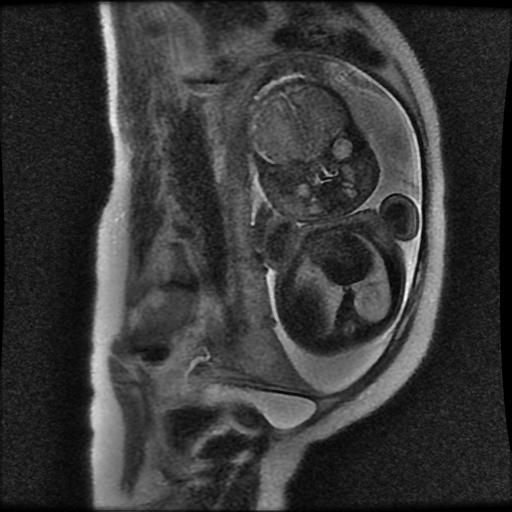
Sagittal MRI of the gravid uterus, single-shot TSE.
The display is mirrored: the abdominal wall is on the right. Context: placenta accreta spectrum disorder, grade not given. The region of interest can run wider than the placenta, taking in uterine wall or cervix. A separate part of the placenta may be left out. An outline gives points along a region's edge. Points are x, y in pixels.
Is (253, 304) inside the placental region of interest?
Yes, it lies within the region.
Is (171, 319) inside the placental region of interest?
No.
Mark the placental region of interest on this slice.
Placental region of interest: outline (263, 62) (223, 90) (220, 115) (236, 228) (238, 359) (245, 371) (261, 380) (309, 391) (272, 334) (272, 310) (259, 265) (247, 241) (246, 178) (240, 152) (240, 119) (244, 105) (268, 67).